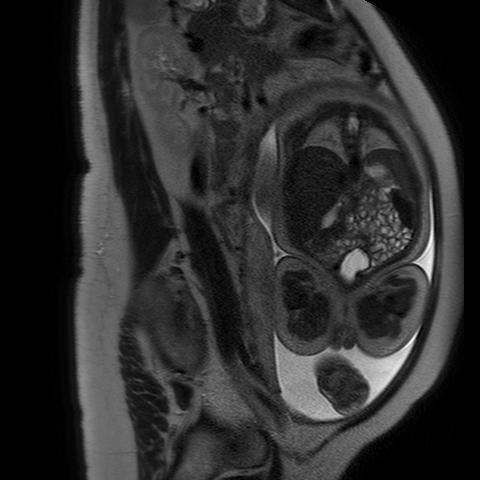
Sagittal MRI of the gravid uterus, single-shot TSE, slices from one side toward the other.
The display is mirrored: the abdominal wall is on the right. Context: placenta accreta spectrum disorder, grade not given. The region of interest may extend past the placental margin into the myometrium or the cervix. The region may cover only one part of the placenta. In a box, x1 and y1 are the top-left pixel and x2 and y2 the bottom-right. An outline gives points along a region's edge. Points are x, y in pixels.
Image 1: placental region of interest, box x1=245 y1=210 x2=273 y2=394.
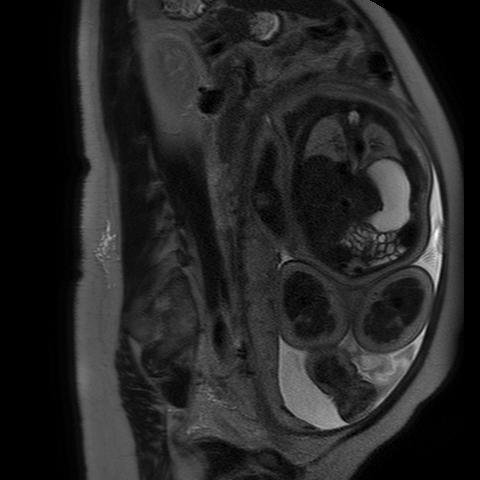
Image 2: region of interest, outline 245,220 241,221 244,325 249,371 264,414 284,432 319,431 282,405 277,385 277,336 266,294 274,254.
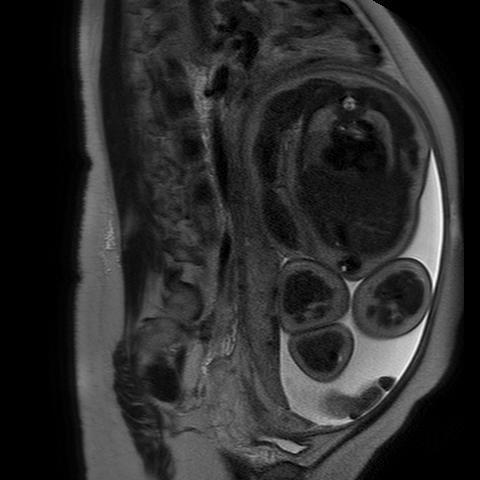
Image 3: region of interest, outline 251,222 245,226 241,271 241,373 255,410 270,423 282,433 312,433 279,389 274,253.
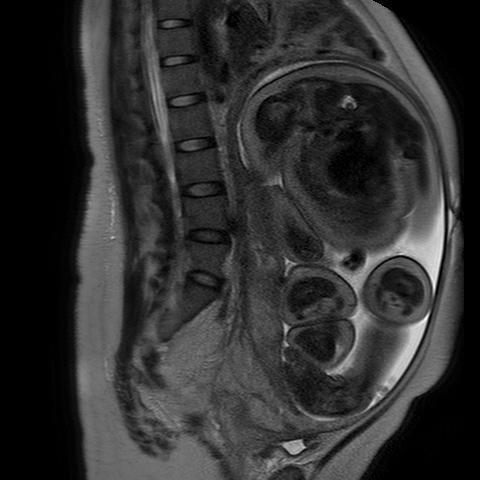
Image 4: region of interest, outline 232,160 240,198 241,303 217,375 215,405 227,436 310,431 312,423 294,407 280,379 281,266 262,227 255,182.
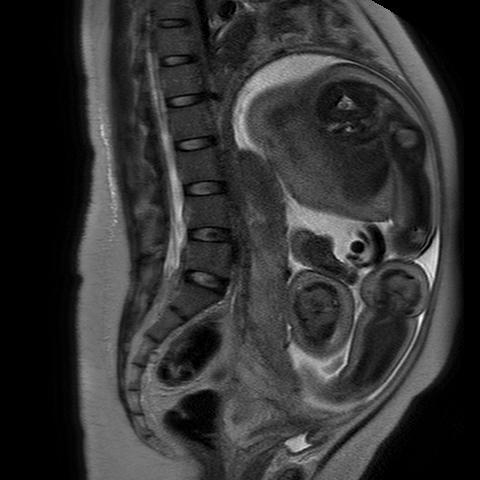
Image 5: region of interest, outline 224,149 229,188 242,215 234,371 222,416 227,440 245,450 291,435 317,412 296,401 300,386 282,336 286,269 276,175 262,158.
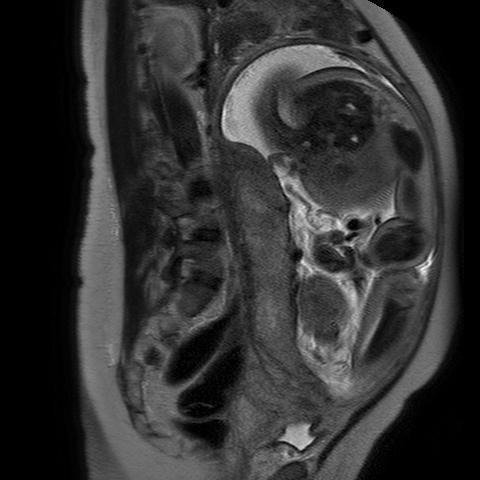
Image 6: region of interest, outline 233,143 214,147 245,321 232,414 236,445 241,445 261,442 286,418 323,408 329,397 292,342 287,207 266,160 255,148.
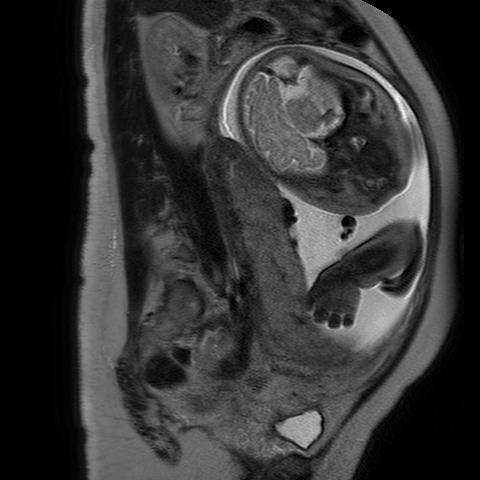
Image 7: region of interest, outline 227,138 208,148 209,179 274,371 316,379 354,369 365,362 316,332 302,311 300,268 283,229 278,193.
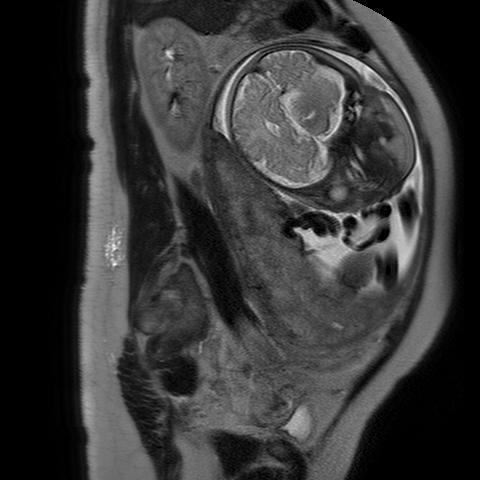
Image 8: region of interest, outline 209,128 203,129 204,167 213,201 244,297 270,343 284,360 315,368 363,351 402,291 339,301 323,296 301,252 279,229 285,209.
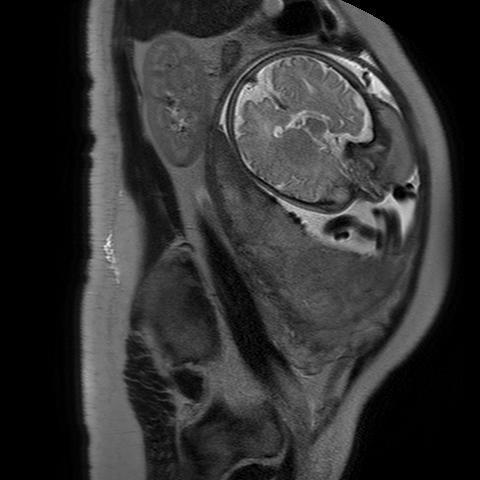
Image 9: region of interest, outline 212,130 210,190 253,283 282,321 305,345 333,348 373,333 401,299 412,256 371,258 313,241 238,172.
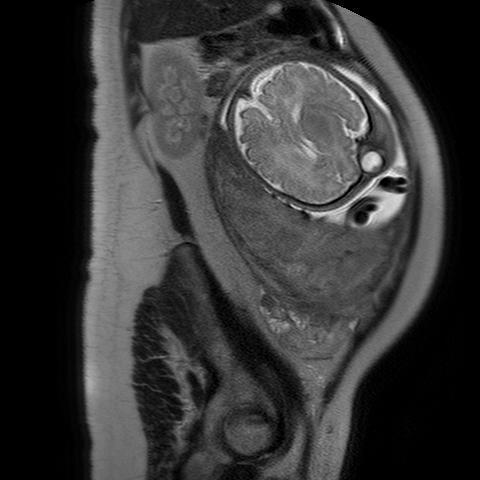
Image 10: region of interest, outline 212,126 206,154 211,188 225,226 271,296 326,315 373,287 399,244 406,212 373,230 298,215 229,161.
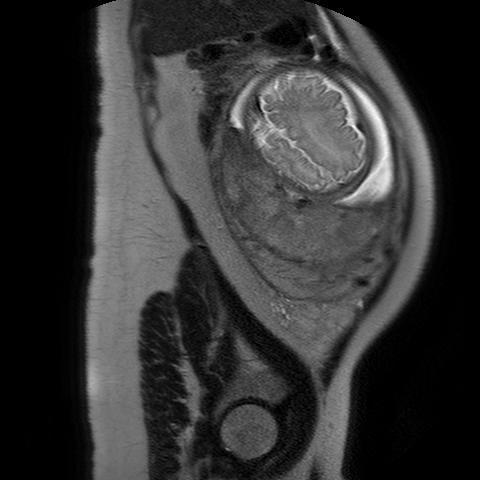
Image 11: region of interest, outline 223,113 210,140 210,166 229,226 249,260 267,283 297,300 347,293 387,250 394,195 373,208 288,201 246,157.
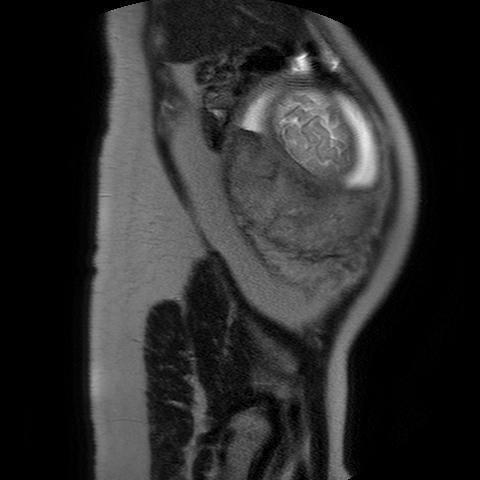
Image 12: region of interest, outline 235,129 222,166 234,207 261,257 291,286 317,284 357,265 387,200 376,190 317,194 302,187 272,166 257,136.